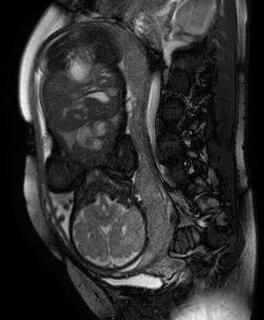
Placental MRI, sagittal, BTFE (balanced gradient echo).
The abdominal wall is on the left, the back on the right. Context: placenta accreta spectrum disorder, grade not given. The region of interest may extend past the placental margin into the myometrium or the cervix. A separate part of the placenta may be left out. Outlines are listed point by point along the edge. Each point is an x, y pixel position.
The region of interest for placenta accreta takes up about 7% of the picture's area. At its thickest the region measures about 10% of its long extent.
Position of the region of interest for placenta accreta: outline 108,23 119,25 135,35 141,41 149,64 151,77 145,112 146,133 158,172 174,201 177,214 169,254 184,262 179,272 168,277 155,275 137,266 150,245 148,214 137,184 140,158 130,123 138,101 131,88 121,40.